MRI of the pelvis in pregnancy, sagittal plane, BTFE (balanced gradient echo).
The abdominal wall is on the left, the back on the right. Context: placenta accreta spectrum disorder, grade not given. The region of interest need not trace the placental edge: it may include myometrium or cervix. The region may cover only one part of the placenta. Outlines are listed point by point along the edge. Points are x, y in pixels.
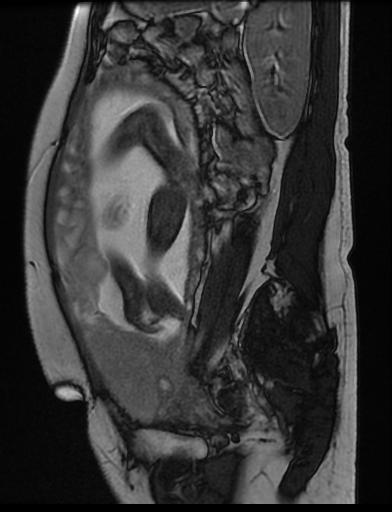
Placental region of interest: outline 77,306 111,327 153,341 171,339 181,331 189,382 181,399 151,420 133,417 109,393 95,366 73,315.
Measurements: The region spans about 20% of the picture's height.